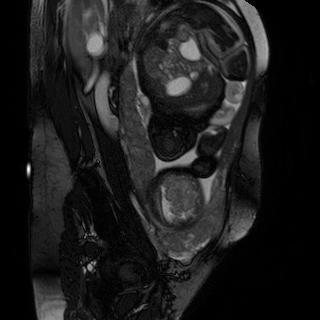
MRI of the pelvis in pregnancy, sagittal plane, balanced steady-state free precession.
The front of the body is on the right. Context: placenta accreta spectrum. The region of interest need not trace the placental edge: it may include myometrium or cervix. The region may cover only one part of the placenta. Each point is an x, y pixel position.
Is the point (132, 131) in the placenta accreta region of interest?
Yes.
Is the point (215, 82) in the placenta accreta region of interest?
No, it is outside.
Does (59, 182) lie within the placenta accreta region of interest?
No.